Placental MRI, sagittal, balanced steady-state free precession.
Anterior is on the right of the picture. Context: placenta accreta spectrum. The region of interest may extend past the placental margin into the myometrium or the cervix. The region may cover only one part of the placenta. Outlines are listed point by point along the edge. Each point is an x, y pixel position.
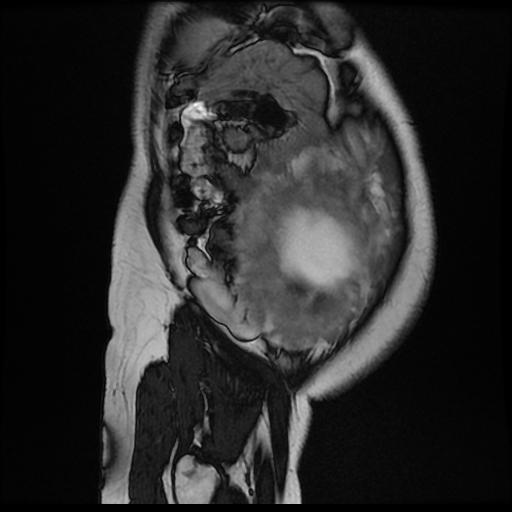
- The placental region of interest is at most about 35% as thick as it is long.
- It spans about 35% of the picture's height.
Position of the placental region of interest: outline (298, 178) (272, 184) (243, 208) (234, 241) (234, 283) (243, 312) (269, 342) (287, 349) (328, 339) (359, 296) (359, 272) (324, 288) (299, 286) (286, 272) (285, 229) (305, 201).